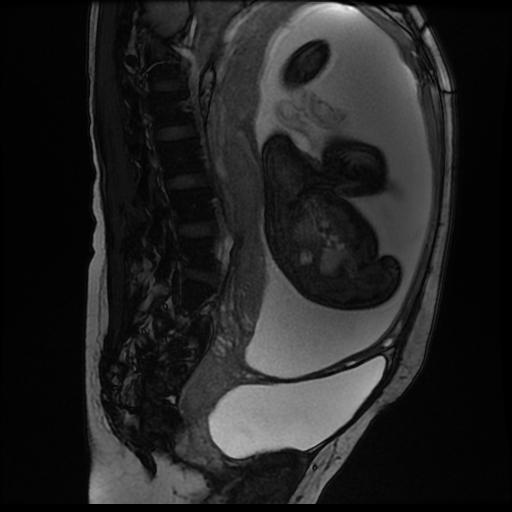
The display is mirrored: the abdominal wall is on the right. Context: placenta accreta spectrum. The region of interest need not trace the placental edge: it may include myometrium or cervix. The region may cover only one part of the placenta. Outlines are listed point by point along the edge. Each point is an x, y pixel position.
MRI of the pelvis in pregnancy, sagittal plane, BTFE (balanced gradient echo).
Position of the placenta accreta region of interest: outline 254,5 232,17 220,34 213,57 214,80 205,131 233,246 230,272 210,314 214,336 178,404 183,416 193,419 240,379 241,352 249,340 262,286 257,243 261,187 251,120 258,97 260,60 276,25 286,15.
- At its thickest the region measures about 10% of its long extent.
- From top to bottom the region covers roughly 80% of the picture.